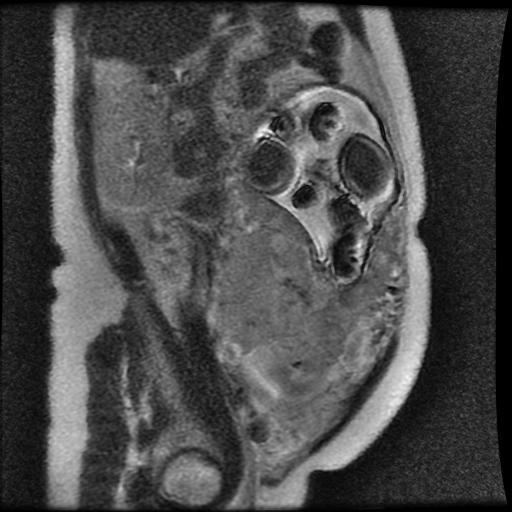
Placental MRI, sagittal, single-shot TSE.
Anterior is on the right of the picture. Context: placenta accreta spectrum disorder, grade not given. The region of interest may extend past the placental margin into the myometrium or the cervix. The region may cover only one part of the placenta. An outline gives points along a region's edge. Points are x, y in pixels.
Measurements: The region of interest for placenta accreta takes up about 12% of the picture's area. From top to bottom the region covers roughly 50% of the picture.
Position of the region of interest for placenta accreta: outline (239, 182) (226, 182) (210, 313) (271, 427) (315, 435) (357, 394) (388, 346) (406, 235) (400, 201) (373, 241) (362, 274) (342, 288) (326, 276) (281, 207).